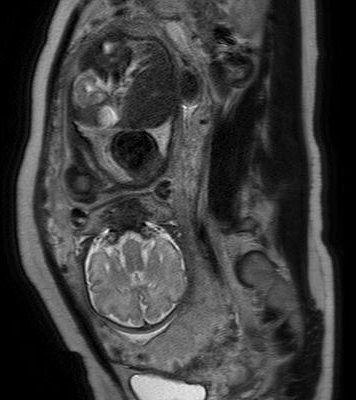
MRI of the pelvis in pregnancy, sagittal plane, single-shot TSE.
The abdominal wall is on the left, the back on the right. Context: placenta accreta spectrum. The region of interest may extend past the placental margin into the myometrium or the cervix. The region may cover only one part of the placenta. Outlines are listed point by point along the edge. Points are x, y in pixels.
Placenta accreta region of interest: outline 194,124 206,133 194,205 196,230 212,280 231,312 236,332 220,356 190,372 138,371 109,357 51,255 40,209 40,189 53,166 65,196 83,298 99,322 131,346 141,348 168,330 186,306 197,281 194,259 179,214 174,156 174,146 181,132.
Measurements: From top to bottom the region covers roughly 60% of the picture. It fills about 9% of the picture.